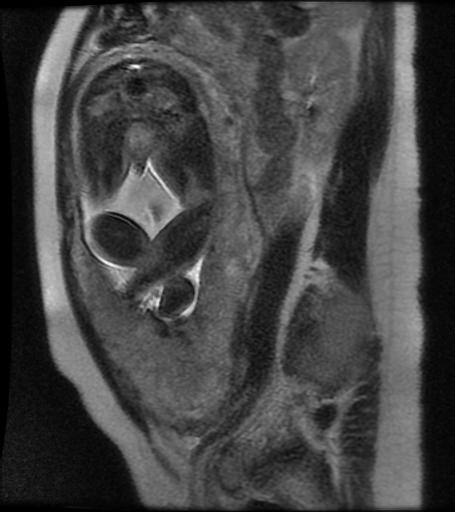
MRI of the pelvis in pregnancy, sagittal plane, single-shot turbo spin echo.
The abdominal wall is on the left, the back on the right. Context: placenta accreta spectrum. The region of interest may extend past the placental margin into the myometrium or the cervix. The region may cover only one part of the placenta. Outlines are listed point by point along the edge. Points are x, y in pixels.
{"region of interest for placenta accreta": "outline (163, 51) (220, 77) (237, 116) (244, 176) (263, 236) (242, 325) (247, 375) (241, 397) (219, 425) (195, 430) (158, 420) (121, 382) (74, 290) (69, 255) (73, 233) (157, 328) (185, 323) (196, 310) (216, 232) (217, 154) (194, 84)"}
From top to bottom the region covers roughly 75% of the picture.